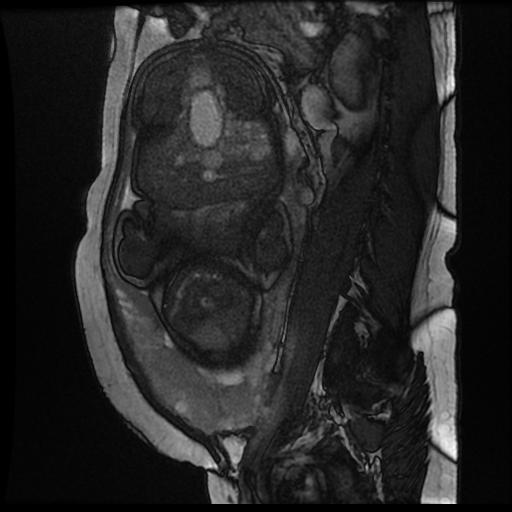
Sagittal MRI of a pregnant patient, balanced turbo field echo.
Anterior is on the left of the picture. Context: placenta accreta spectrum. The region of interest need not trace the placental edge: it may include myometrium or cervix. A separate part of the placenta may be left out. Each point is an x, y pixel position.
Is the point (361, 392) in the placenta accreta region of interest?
No, it lies outside the region.
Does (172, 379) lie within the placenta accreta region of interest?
Yes, it lies within the region.